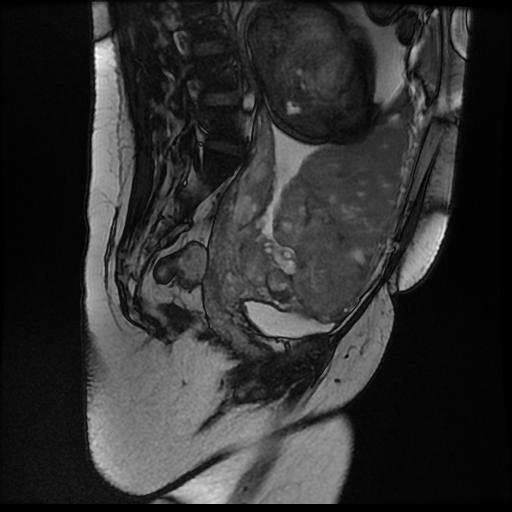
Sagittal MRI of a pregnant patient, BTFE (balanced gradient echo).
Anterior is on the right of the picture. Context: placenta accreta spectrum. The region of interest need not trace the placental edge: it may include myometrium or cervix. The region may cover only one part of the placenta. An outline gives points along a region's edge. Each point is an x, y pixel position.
- The placental region of interest takes up about 12% of the picture's area.
- It spans about 45% of the picture's height.
Position of the placental region of interest: outline 405,85 357,143 320,150 296,172 272,217 275,238 288,247 270,247 260,225 271,198 273,148 255,91 253,145 210,233 205,298 215,319 240,324 245,301 330,323 359,304 381,274 420,155 425,115.